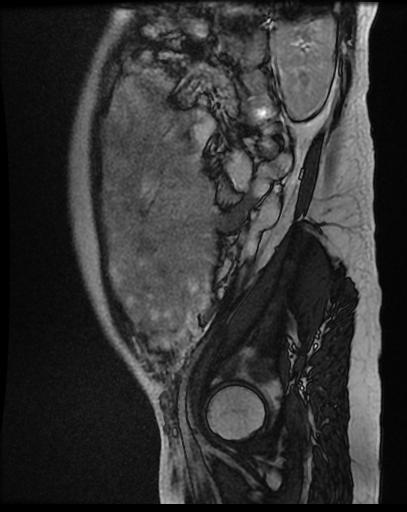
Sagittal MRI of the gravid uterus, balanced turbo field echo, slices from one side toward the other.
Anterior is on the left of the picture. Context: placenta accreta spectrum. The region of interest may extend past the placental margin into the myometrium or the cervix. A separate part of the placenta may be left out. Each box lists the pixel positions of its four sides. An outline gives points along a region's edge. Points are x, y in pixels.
Image 1: placenta accreta region of interest, box left=102, top=79, right=222, bottom=347.
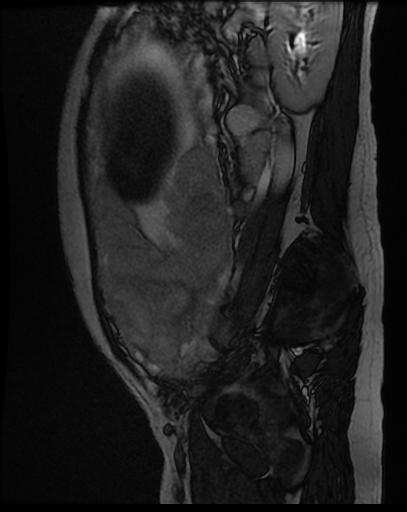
Image 2: region of interest, box left=85, top=146, right=232, bottom=380.
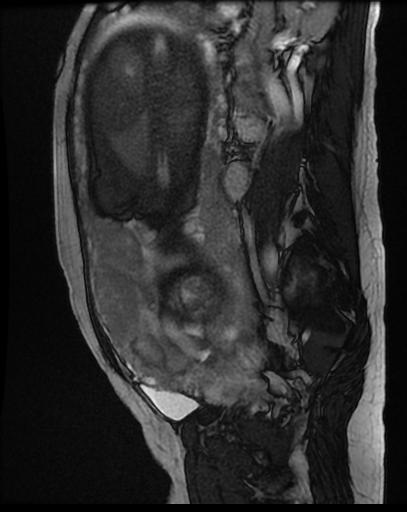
Image 3: region of interest, outline (209, 146) (220, 193) (235, 206) (262, 305) (260, 390) (228, 402) (194, 399) (131, 378) (94, 304) (82, 201) (82, 195) (137, 237) (162, 308) (185, 333) (206, 338) (232, 290) (200, 231).
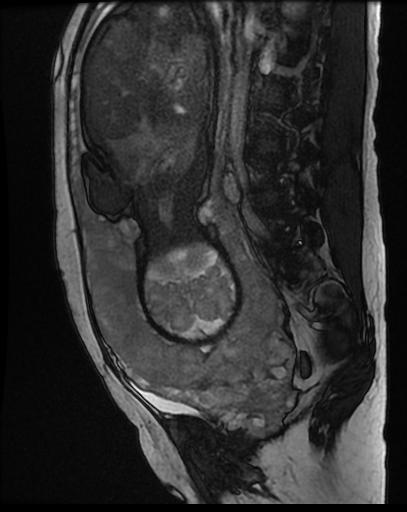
Image 4: region of interest, outline (74, 164) (89, 210) (107, 223) (127, 219) (139, 229) (133, 240) (133, 287) (142, 319) (158, 340) (197, 352) (220, 345) (242, 311) (242, 283) (220, 223) (219, 201) (224, 191) (256, 260) (282, 301) (283, 332) (292, 361) (289, 375) (299, 393) (279, 423) (251, 436) (186, 404) (144, 391) (124, 369) (97, 323) (91, 300) (74, 203).
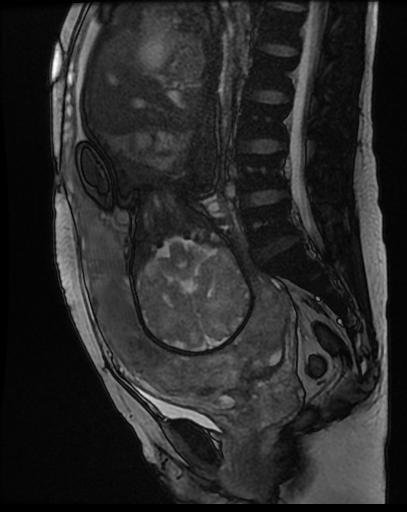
Image 5: region of interest, outline (67, 180) (104, 218) (115, 237) (141, 330) (179, 356) (230, 350) (238, 344) (251, 317) (252, 284) (233, 234) (231, 208) (252, 260) (285, 287) (296, 307) (298, 387) (290, 409) (253, 426) (213, 420) (156, 397) (114, 369) (86, 290).
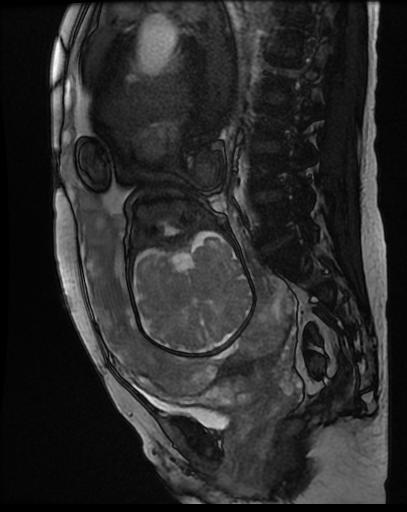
Image 6: region of interest, outline (64, 182) (79, 184) (96, 195) (120, 219) (123, 286) (131, 320) (145, 341) (185, 359) (222, 361) (231, 357) (254, 316) (257, 285) (237, 209) (260, 256) (289, 288) (294, 301) (295, 375) (300, 385) (297, 403) (237, 422) (207, 406) (173, 405) (123, 377) (103, 346) (87, 302).
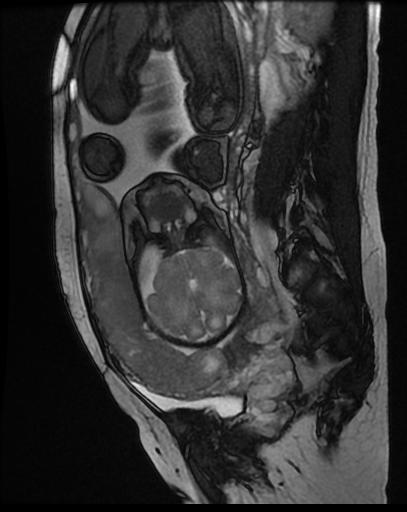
Image 7: region of interest, outline (244, 134) (247, 148) (240, 183) (241, 223) (267, 270) (289, 325) (286, 353) (292, 384) (279, 407) (268, 410) (232, 395) (170, 397) (127, 374) (94, 313) (74, 183) (91, 182) (108, 196) (128, 284) (154, 337) (187, 355) (224, 348) (250, 310) (251, 289) (228, 208) (233, 140).
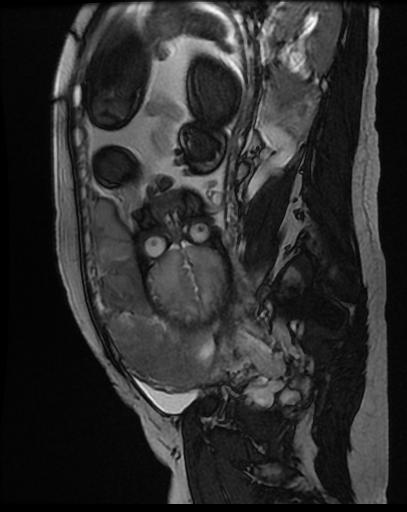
Image 8: region of interest, outline (85, 192) (104, 199) (123, 223) (142, 288) (164, 328) (205, 331) (228, 312) (236, 294) (237, 253) (254, 292) (253, 311) (274, 341) (278, 373) (238, 387) (228, 379) (180, 392) (164, 391) (137, 379) (101, 321) (93, 296) (84, 245).
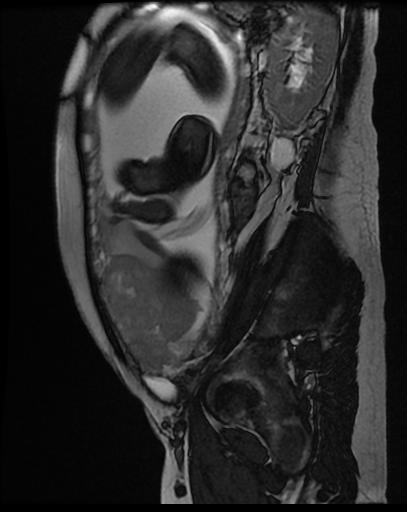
Image 9: region of interest, outline (91, 195) (148, 247) (182, 292) (204, 277) (210, 289) (207, 325) (189, 361) (170, 378) (145, 372) (100, 291) (91, 264).